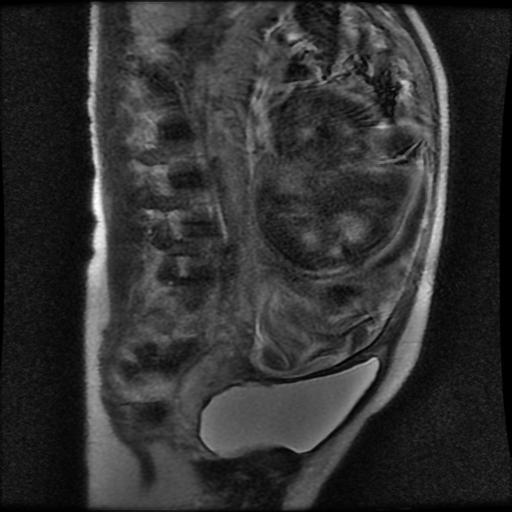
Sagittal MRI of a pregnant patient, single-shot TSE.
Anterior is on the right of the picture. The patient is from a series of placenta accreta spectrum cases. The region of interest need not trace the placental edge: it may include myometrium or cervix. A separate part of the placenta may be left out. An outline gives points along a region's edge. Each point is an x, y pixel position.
Placenta accreta region of interest: outline (265, 13) (235, 18) (214, 46) (209, 68) (205, 87) (208, 135) (230, 262) (210, 342) (181, 377) (181, 404) (209, 397) (256, 373) (249, 361) (253, 286) (243, 121).
- The region fills about 6% of the picture.
- It is at most about 10% as thick as it is long.